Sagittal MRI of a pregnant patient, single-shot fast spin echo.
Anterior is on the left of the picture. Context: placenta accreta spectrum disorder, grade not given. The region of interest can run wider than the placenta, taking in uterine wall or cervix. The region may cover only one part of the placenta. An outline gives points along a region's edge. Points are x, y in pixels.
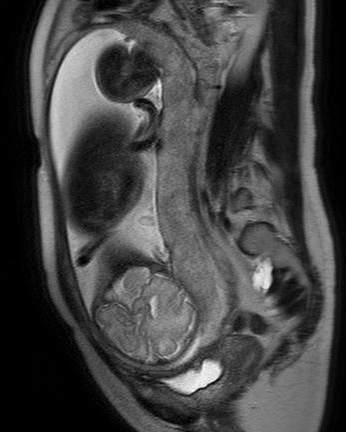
{"placental region of interest": "outline (128, 20) (163, 24) (194, 70) (199, 126) (195, 184) (203, 219) (233, 269) (235, 313) (226, 325) (232, 334) (251, 336) (259, 347) (256, 365) (243, 379) (229, 379) (219, 358) (195, 359) (203, 337) (201, 305) (173, 271) (161, 227) (163, 68) (141, 43) (116, 28)"}
The region takes up about 10% of the picture's area.